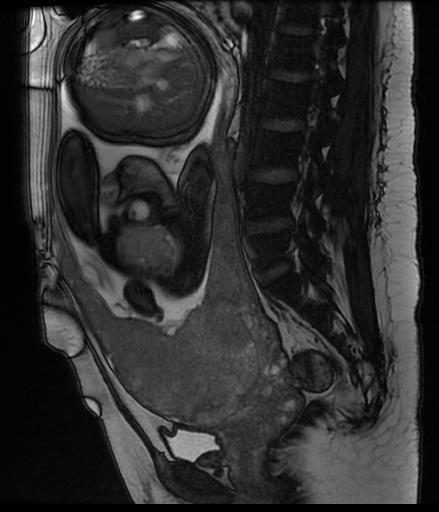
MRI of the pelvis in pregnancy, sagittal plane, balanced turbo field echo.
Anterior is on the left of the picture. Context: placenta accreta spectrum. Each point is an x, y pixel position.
Maternal vertebral body: (286, 100) and (272, 149).
Myometrium: (224, 152).
Fetal limb: (196, 187).
Fetal trunk: (146, 246).
Subcutaneous fat: (384, 257) and (345, 463).
Placenta: (179, 345).